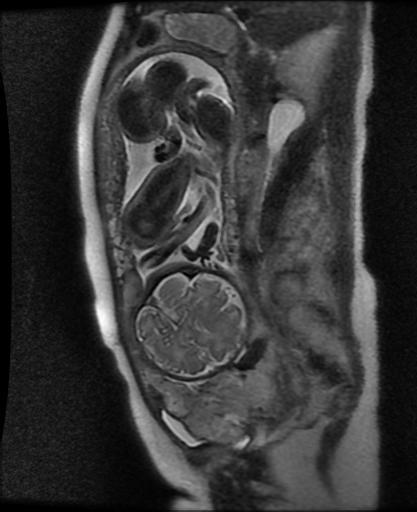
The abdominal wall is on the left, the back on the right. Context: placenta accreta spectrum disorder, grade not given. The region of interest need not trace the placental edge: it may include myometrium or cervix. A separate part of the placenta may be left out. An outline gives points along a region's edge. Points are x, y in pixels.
Placental MRI, sagittal, single-shot TSE.
Position of the region of interest for placenta accreta: outline 131,262 142,276 142,287 128,312 132,339 162,376 178,381 192,394 224,379 251,348 253,323 236,269 243,267 257,301 296,360 304,384 290,420 269,433 250,432 232,445 198,438 161,407 127,346 121,306.
- The region spans about 35% of the picture's height.
- It takes up about 6% of the picture's area.